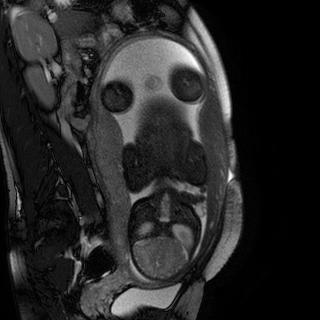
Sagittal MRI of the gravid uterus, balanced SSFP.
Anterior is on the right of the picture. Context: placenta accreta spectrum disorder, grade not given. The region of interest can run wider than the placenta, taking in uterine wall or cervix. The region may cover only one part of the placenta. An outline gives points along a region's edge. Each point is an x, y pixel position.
From top to bottom the region of interest for placenta accreta covers roughly 70% of the picture. It is at most about 15% as thick as it is long.
{"region of interest for placenta accreta": "outline (95, 84) (88, 141) (95, 178) (104, 196) (117, 263) (115, 271) (99, 282) (88, 285) (87, 297) (100, 300) (127, 288) (132, 283) (133, 275) (128, 256) (126, 219) (129, 201) (120, 161) (120, 129) (101, 103)"}